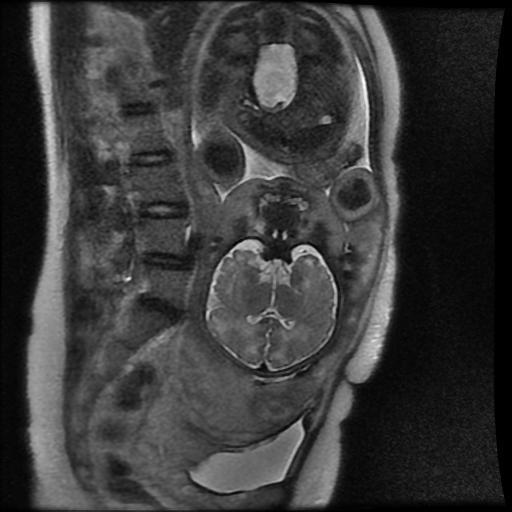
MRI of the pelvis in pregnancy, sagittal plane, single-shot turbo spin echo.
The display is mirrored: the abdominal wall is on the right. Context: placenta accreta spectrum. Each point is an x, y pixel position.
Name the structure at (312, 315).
Fetal brain.
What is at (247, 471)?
Maternal bladder.
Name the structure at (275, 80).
Fetal trunk.
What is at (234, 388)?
Placenta.